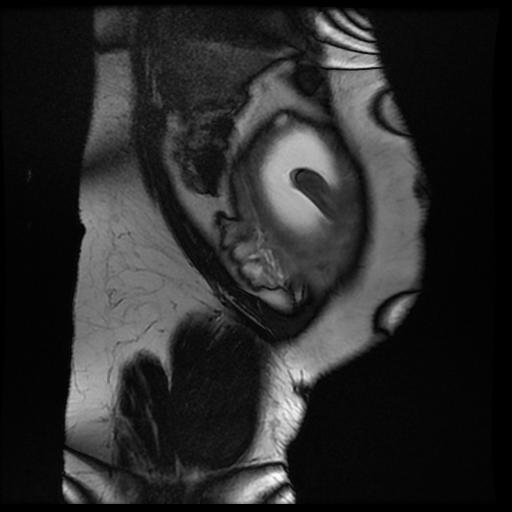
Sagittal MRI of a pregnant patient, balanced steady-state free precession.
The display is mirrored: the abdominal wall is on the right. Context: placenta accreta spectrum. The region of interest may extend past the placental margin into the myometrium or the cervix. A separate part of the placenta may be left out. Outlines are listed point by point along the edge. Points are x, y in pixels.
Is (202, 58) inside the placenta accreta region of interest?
No.
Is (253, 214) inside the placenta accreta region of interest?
Yes, it lies within the region.
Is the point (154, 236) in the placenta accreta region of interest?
No, it lies outside the region.
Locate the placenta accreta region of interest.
Placenta accreta region of interest: outline 269,121 253,131 232,163 229,192 239,228 256,238 285,282 322,284 341,270 354,234 359,206 356,177 342,141 326,126 315,123 331,148 343,191 337,215 328,227 301,237 281,222 260,190 259,169 269,139.